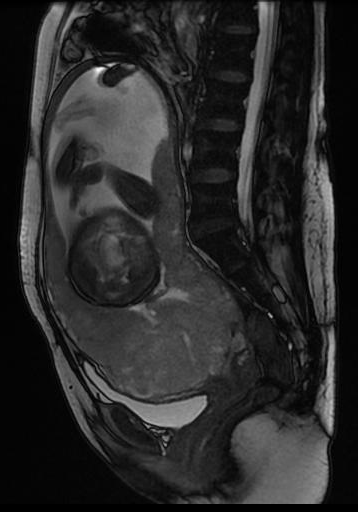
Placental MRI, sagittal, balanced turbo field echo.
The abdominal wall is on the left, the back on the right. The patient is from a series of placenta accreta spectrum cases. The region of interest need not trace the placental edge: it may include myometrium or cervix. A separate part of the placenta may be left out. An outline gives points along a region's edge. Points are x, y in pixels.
The region of interest for placenta accreta takes up about 13% of the picture's area. It spans about 50% of the picture's height.
{"region of interest for placenta accreta": "outline (165, 139) (175, 142) (183, 233) (234, 298) (255, 352) (255, 375) (219, 401) (201, 392) (154, 405) (117, 393) (73, 345) (46, 289) (47, 196) (64, 246) (65, 273) (83, 303) (124, 313) (168, 295) (167, 264) (154, 231) (158, 195) (152, 179) (157, 147)"}